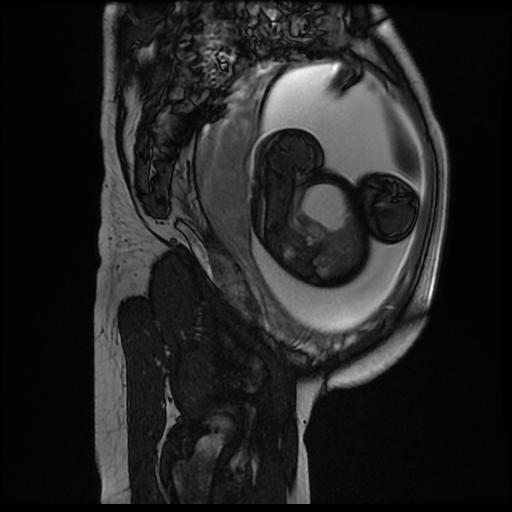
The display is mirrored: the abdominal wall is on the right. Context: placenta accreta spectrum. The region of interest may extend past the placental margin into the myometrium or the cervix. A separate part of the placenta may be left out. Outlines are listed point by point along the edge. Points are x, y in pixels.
Sagittal MRI of a pregnant patient, balanced steady-state free precession.
Placental region of interest: outline 275,62 243,73 230,83 224,112 201,128 193,175 205,217 242,269 266,330 283,344 303,351 308,361 320,362 331,353 346,350 357,336 317,335 304,330 270,294 247,244 246,156 261,99 281,69.
- The region spans about 60% of the picture's height.